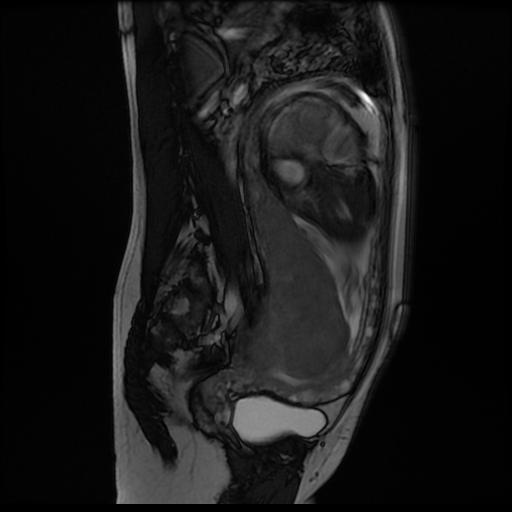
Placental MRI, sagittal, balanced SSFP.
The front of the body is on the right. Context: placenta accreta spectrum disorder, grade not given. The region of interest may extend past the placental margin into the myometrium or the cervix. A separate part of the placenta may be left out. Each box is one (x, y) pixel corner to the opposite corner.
Placental region of interest: box (237, 185) to (350, 404).
The region fills about 6% of the picture. From top to bottom the region covers roughly 45% of the picture.